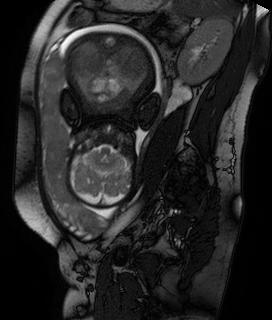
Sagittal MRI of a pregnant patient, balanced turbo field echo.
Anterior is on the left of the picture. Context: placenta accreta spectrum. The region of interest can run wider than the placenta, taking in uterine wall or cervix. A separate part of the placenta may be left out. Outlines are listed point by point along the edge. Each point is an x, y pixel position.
Measurements: The placental region of interest spans about 65% of the picture's height.
Placental region of interest: outline (63, 35) (58, 55) (64, 82) (58, 88) (54, 106) (66, 128) (65, 188) (72, 199) (100, 215) (105, 221) (99, 236) (83, 240) (71, 234) (52, 213) (42, 178) (37, 103) (39, 68) (50, 47).